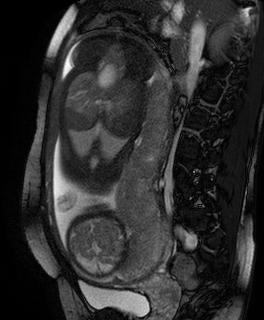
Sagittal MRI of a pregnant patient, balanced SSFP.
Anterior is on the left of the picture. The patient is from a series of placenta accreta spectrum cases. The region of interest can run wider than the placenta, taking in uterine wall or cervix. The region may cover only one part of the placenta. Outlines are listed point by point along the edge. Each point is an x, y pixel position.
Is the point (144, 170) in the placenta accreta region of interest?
Yes.
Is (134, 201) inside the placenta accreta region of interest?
Yes.
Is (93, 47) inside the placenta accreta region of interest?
No, it is outside.
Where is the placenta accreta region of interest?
Placenta accreta region of interest: outline (159, 75) (170, 87) (171, 141) (158, 192) (173, 244) (166, 271) (180, 290) (176, 310) (172, 311) (161, 311) (142, 293) (117, 285) (124, 281) (119, 272) (127, 258) (133, 229) (117, 206) (116, 194) (144, 127) (152, 84).